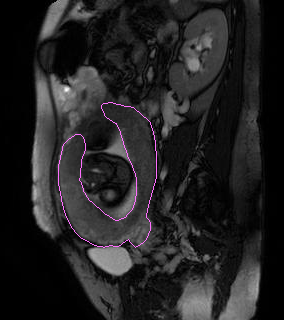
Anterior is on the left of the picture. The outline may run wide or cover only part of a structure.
MRI of the pelvis in pregnancy, sagittal plane, BTFE (balanced gradient echo), with an outline drawn in.
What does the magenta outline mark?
The placenta accreta region of interest. From top to bottom the region covers roughly 45% of the picture. It takes up about 7% of the picture's area.